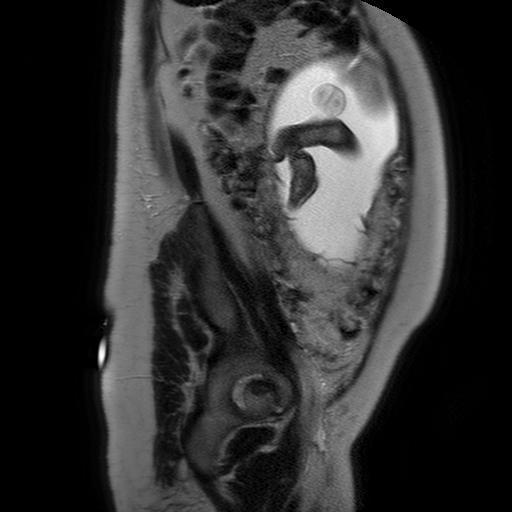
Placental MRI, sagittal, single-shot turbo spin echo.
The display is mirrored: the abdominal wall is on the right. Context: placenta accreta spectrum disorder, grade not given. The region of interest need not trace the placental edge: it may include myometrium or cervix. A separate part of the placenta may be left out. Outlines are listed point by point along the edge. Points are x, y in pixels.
- The placental region of interest spans about 40% of the picture's height.
Position of the placental region of interest: outline (398, 157) (371, 214) (365, 251) (346, 266) (323, 261) (298, 242) (262, 167) (257, 207) (274, 269) (290, 320) (313, 350) (341, 353) (365, 321) (398, 228) (404, 194).